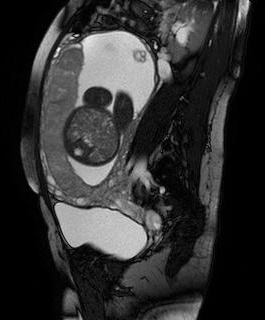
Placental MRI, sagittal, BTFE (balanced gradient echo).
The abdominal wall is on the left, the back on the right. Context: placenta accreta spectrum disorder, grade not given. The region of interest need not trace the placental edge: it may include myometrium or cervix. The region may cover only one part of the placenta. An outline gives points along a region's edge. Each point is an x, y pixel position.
{"region of interest for placenta accreta": "outline 70,47 81,50 76,76 78,96 63,122 61,145 66,160 84,183 93,186 103,182 127,128 137,121 127,156 128,194 116,205 77,206 57,198 47,186 39,152 40,108 48,70 54,58"}
The region spans about 50% of the picture's height. It fills about 7% of the picture.